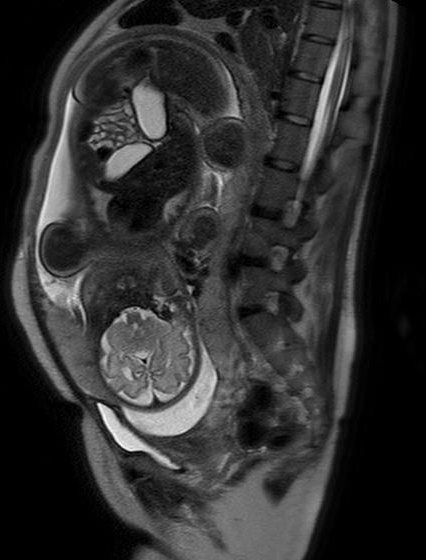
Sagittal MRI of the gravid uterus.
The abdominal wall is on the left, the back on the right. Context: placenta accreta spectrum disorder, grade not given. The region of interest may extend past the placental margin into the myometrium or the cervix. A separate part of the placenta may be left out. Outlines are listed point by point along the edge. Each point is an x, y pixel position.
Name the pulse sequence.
Single-shot turbo spin echo (ssh-TSE).
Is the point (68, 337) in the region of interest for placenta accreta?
Yes, it lies within the region.
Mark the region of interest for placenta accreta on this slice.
Region of interest for placenta accreta: outline (47, 304) (63, 310) (78, 322) (105, 387) (118, 405) (85, 390) (75, 379) (58, 354) (44, 322).